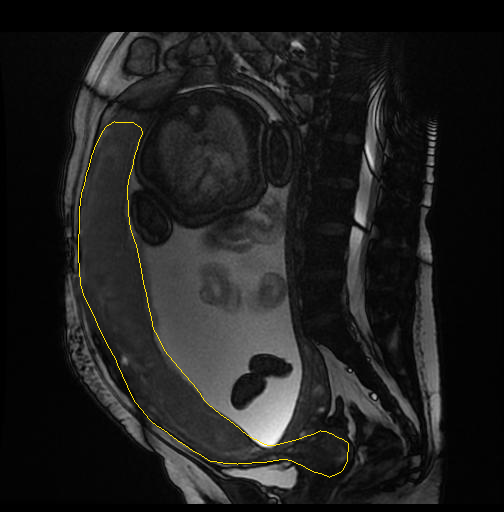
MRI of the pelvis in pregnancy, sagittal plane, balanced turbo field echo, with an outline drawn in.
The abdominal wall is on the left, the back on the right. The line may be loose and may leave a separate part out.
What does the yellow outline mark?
The placenta accreta region of interest. It is at most about 15% as thick as it is long.